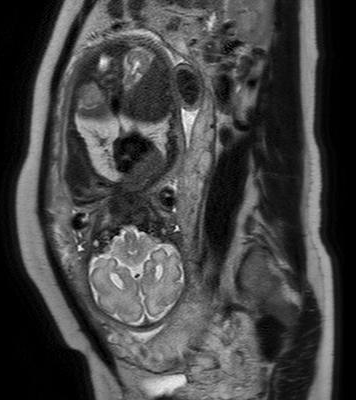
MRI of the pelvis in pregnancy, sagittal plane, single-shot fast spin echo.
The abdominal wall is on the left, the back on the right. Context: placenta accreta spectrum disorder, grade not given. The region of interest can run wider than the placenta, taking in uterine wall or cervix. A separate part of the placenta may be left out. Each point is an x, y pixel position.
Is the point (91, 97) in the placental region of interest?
No, it is outside.
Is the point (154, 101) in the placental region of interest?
No, it lies outside the region.
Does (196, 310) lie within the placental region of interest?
Yes.